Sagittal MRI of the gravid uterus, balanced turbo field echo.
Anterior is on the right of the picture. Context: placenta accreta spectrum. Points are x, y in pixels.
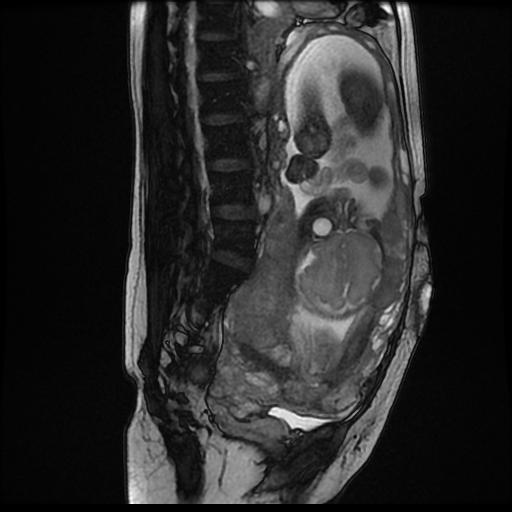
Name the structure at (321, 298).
Fetal brain.
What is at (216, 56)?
Maternal vertebral body.
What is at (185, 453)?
Gluteal muscle.
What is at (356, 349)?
Placenta.